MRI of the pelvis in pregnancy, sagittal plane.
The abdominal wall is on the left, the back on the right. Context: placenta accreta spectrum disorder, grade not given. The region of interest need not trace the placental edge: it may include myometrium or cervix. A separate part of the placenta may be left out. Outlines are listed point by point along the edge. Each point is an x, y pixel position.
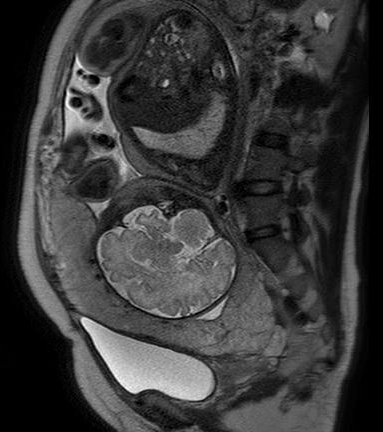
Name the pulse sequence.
Single-shot TSE.
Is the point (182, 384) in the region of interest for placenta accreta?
No.
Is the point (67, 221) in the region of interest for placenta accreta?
Yes.
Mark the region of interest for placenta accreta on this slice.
Region of interest for placenta accreta: outline (54, 170) (75, 200) (90, 212) (94, 224) (88, 241) (90, 262) (100, 281) (123, 307) (151, 320) (173, 324) (220, 320) (231, 299) (244, 248) (259, 267) (282, 328) (285, 349) (281, 355) (189, 355) (158, 341) (113, 331) (76, 311) (52, 274) (41, 245) (36, 207) (42, 186).